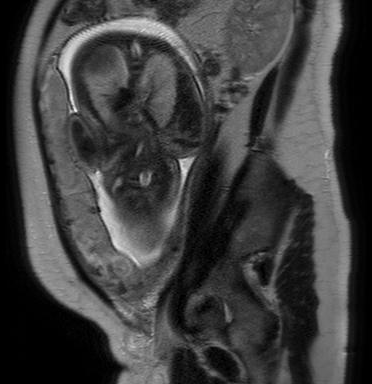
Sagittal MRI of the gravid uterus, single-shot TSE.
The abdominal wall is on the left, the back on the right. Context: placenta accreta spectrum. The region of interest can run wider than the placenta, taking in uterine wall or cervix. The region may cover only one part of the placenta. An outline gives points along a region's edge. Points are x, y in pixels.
Position of the region of interest for placenta accreta: outline (55, 54) (54, 67) (63, 78) (66, 96) (70, 154) (93, 186) (95, 212) (103, 229) (138, 271) (138, 279) (125, 291) (114, 291) (95, 279) (68, 237) (52, 189) (36, 92).
Measurements: The region takes up about 5% of the picture's area.